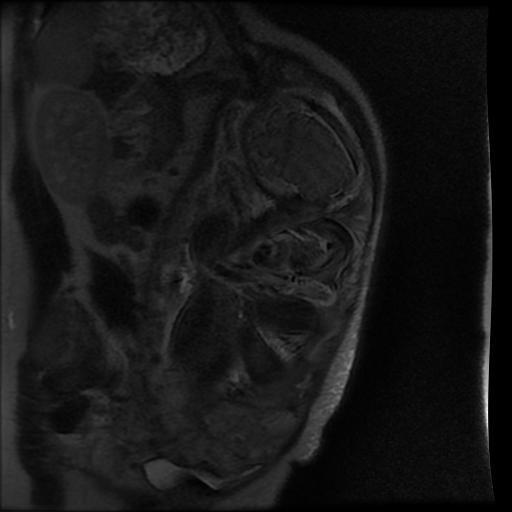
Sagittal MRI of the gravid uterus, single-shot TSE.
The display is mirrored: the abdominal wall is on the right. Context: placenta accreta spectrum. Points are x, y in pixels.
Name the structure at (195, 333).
Fetal trunk.
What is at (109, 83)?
Maternal bowel.
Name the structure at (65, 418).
Rectum or sigmoid colon.